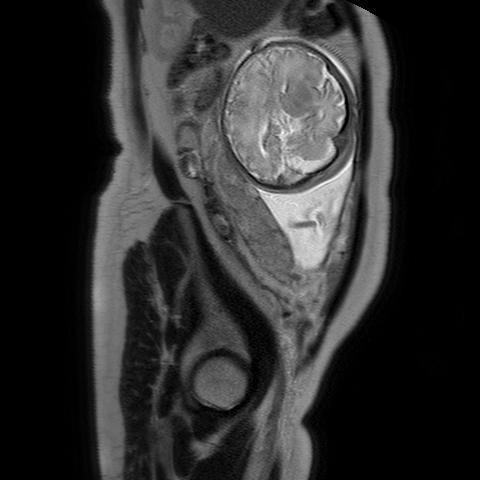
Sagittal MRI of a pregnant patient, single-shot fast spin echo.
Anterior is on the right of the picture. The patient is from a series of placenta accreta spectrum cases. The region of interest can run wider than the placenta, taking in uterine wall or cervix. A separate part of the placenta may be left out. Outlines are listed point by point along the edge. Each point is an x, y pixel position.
- At its thickest the placental region of interest measures about 20% of its long extent.
Placental region of interest: outline 211,111 201,138 206,174 241,256 262,286 287,301 293,293 292,260 264,203 216,139.